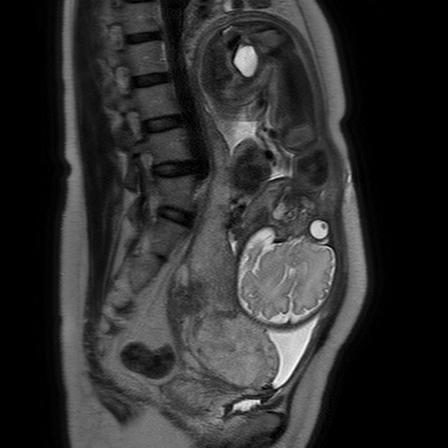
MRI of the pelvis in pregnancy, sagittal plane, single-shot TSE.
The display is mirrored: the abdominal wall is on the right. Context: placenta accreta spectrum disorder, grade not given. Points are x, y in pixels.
Maternal vertebral body: (154, 101).
Fetal brain: (271, 290).
Placenta: (189, 300).
Rectum or sigmoid colon: (154, 365).